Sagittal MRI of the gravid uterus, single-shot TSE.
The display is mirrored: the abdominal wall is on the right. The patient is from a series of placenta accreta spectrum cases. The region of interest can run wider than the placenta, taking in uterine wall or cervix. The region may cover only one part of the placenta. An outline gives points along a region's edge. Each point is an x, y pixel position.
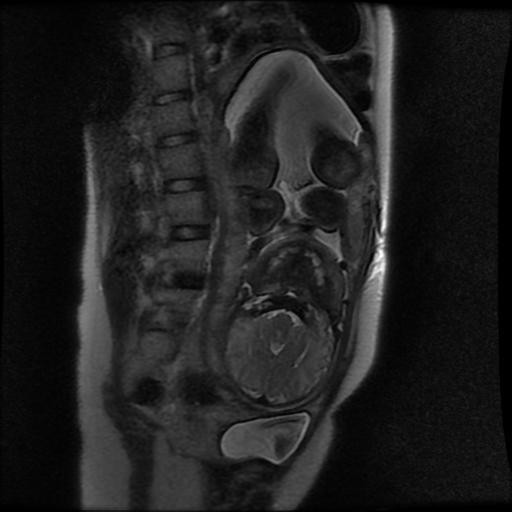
The placenta accreta region of interest fills about 2% of the picture.
Position of the placenta accreta region of interest: outline 220,126 211,150 219,178 222,237 213,261 213,286 203,326 203,356 213,380 228,389 220,374 218,337 223,313 244,277 244,242 229,176 225,148 228,134.